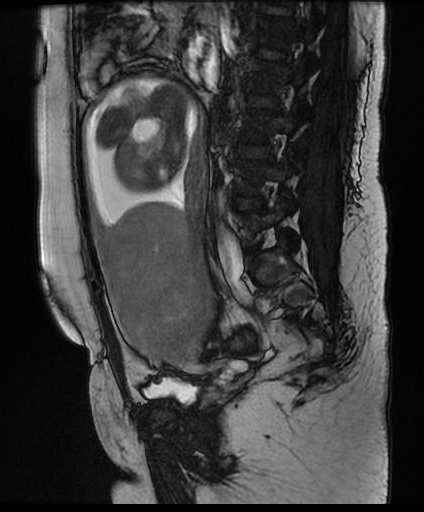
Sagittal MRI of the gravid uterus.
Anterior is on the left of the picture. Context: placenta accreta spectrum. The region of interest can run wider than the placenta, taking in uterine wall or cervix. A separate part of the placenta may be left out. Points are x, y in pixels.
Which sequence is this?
Balanced steady-state free precession.
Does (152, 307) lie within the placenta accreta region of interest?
Yes.
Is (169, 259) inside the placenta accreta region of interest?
Yes, it is inside.
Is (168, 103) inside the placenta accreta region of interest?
No, it is outside.